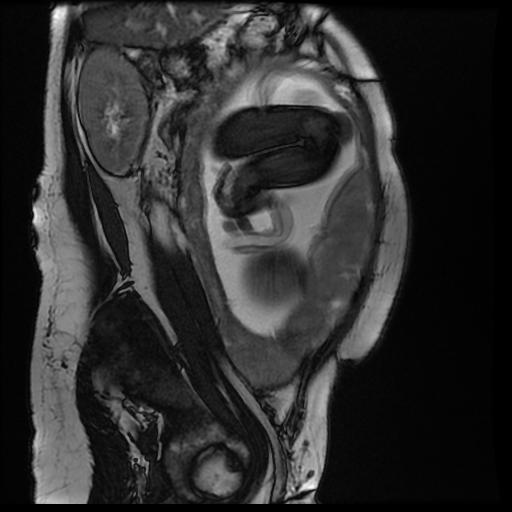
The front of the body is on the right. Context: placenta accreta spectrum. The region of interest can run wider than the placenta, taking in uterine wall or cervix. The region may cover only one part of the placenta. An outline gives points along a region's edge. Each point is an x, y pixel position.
Placental MRI, sagittal, BTFE (balanced gradient echo).
The region of interest for placenta accreta spans about 50% of the picture's height.
Position of the region of interest for placenta accreta: outline 193,130 183,156 183,214 190,252 207,287 214,319 226,346 247,379 268,388 287,381 322,345 347,309 361,279 371,241 373,211 366,155 354,166 337,194 313,261 310,282 298,306 287,324 265,342 249,335 225,315 207,268 197,195.